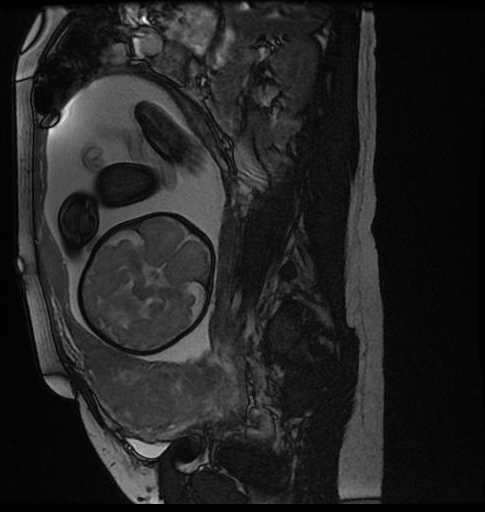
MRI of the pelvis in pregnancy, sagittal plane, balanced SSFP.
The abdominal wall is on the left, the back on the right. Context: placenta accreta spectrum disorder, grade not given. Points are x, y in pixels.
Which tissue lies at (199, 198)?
Amniotic fluid.
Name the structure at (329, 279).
Paraspinal muscle.
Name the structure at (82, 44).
Maternal bowel.
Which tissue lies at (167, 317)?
Fetal brain.
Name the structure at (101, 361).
Placenta.